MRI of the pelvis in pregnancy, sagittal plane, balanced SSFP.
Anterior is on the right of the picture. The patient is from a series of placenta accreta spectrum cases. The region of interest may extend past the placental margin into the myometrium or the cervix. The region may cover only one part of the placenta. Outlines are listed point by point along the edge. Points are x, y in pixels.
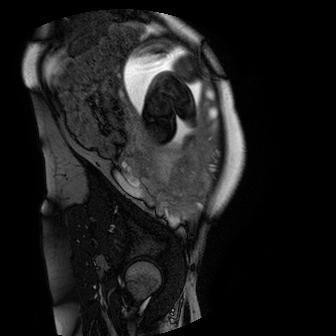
The region of interest for placenta accreta takes up about 3% of the picture's area. It spans about 35% of the picture's height.
Region of interest for placenta accreta: outline 203,109 195,140 175,161 168,177 169,206 184,221 202,207 213,188 219,158 218,130.